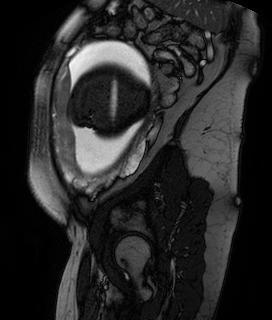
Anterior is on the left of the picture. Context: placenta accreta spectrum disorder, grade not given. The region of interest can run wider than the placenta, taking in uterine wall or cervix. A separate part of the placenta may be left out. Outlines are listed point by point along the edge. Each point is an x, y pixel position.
Sagittal MRI of a pregnant patient, balanced steady-state free precession.
- The placenta accreta region of interest fills about 3% of the picture.
- It is at most about 20% as thick as it is long.
Position of the placenta accreta region of interest: outline (66, 60) (69, 81) (64, 102) (65, 122) (74, 134) (74, 165) (82, 171) (94, 174) (96, 177) (96, 181) (88, 191) (74, 188) (61, 172) (52, 142) (50, 120) (52, 84) (62, 61).